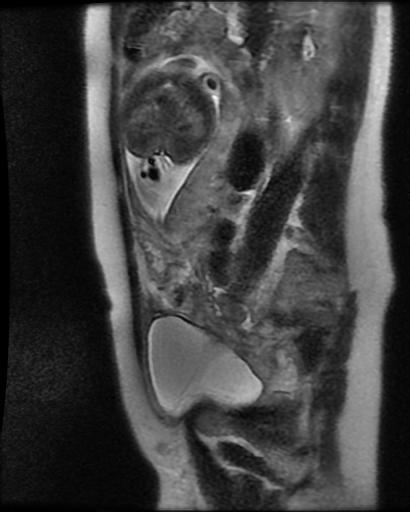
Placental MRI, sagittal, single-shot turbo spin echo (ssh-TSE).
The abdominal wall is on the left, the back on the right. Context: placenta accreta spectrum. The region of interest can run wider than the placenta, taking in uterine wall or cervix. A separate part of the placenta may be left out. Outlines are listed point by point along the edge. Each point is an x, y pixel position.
The placenta accreta region of interest spans about 35% of the picture's height. It takes up about 2% of the picture's area.
Placenta accreta region of interest: outline 226,71 244,104 225,160 222,198 209,225 188,246 172,244 164,223 191,172 209,149 222,126 223,81.